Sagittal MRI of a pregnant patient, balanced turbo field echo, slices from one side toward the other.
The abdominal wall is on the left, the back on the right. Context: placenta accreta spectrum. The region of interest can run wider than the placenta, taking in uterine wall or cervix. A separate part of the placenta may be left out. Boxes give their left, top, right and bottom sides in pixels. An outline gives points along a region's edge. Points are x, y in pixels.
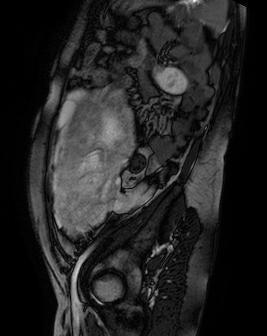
Image 1: region of interest for placenta accreta, box left=51, top=97, right=129, bottom=234.
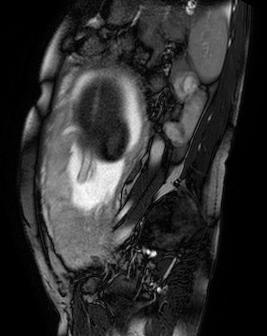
Image 2: region of interest, outline (64, 100) (68, 100) (65, 123) (70, 131) (65, 163) (69, 205) (80, 214) (102, 205) (112, 206) (109, 252) (101, 261) (78, 268) (60, 262) (44, 228) (41, 208) (41, 155) (49, 113).
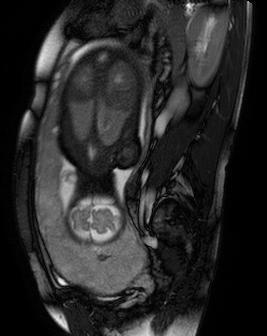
Image 3: region of interest, outline (67, 62) (55, 90) (53, 134) (59, 157) (57, 190) (63, 220) (78, 245) (105, 247) (113, 245) (124, 235) (130, 213) (137, 240) (146, 247) (146, 269) (150, 278) (142, 285) (115, 296) (96, 295) (63, 277) (54, 268) (37, 229) (33, 195) (35, 151) (48, 92) (57, 69).
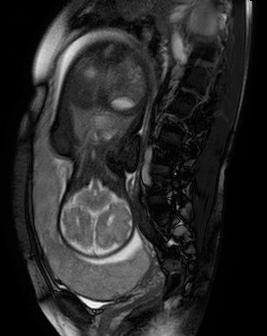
Image 4: region of interest, outline (51, 81) (46, 119) (46, 152) (57, 177) (59, 198) (56, 229) (60, 240) (73, 256) (84, 263) (113, 267) (137, 255) (143, 246) (144, 235) (162, 278) (158, 291) (154, 293) (133, 293) (110, 302) (97, 301) (74, 292) (63, 282) (56, 282) (49, 273) (34, 226) (33, 146) (35, 129).
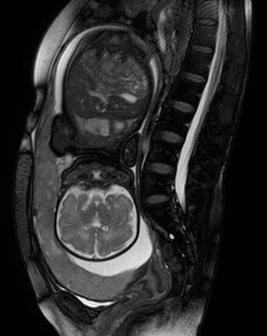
Image 5: region of interest, outline (51, 106) (46, 146) (53, 159) (56, 175) (50, 212) (57, 245) (70, 263) (99, 277) (133, 275) (146, 268) (155, 254) (166, 276) (166, 284) (160, 293) (143, 298) (132, 292) (113, 301) (94, 301) (64, 289) (50, 272) (41, 255) (34, 229) (32, 175) (39, 121).
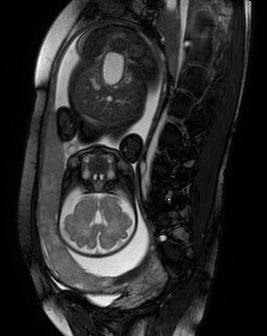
Image 6: region of interest, outline (49, 111) (52, 112) (53, 127) (60, 146) (56, 219) (62, 249) (87, 277) (122, 276) (137, 269) (152, 251) (161, 269) (162, 283) (149, 292) (130, 296) (124, 291) (113, 295) (92, 295) (56, 281) (48, 270) (37, 232) (36, 199) (40, 141).
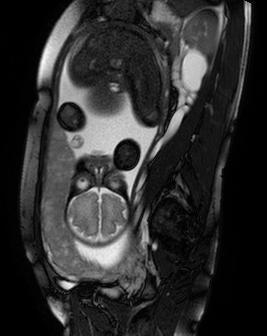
Image 7: region of interest, outline (52, 117) (62, 129) (72, 154) (71, 175) (63, 200) (63, 219) (67, 231) (79, 252) (100, 266) (119, 270) (117, 277) (111, 280) (69, 281) (59, 277) (47, 263) (40, 232) (40, 197).
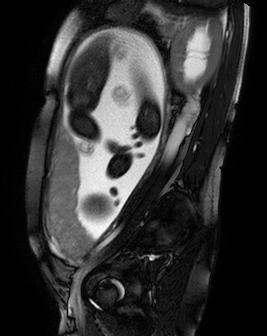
Image 8: region of interest, outline (56, 126) (65, 132) (76, 160) (75, 212) (85, 232) (95, 240) (82, 262) (56, 258) (44, 230) (43, 191).
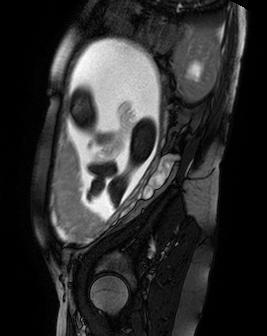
Image 9: region of interest, outline (61, 128) (76, 155) (79, 199) (89, 210) (108, 221) (106, 229) (91, 245) (85, 247) (64, 241) (56, 232) (51, 218) (52, 170).
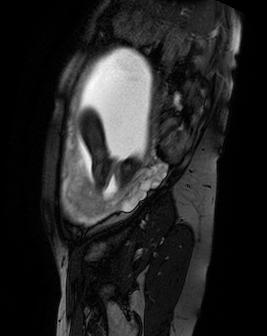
Image 10: region of interest, outline (67, 120) (76, 136) (86, 176) (108, 206) (108, 211) (93, 223) (71, 219) (63, 210).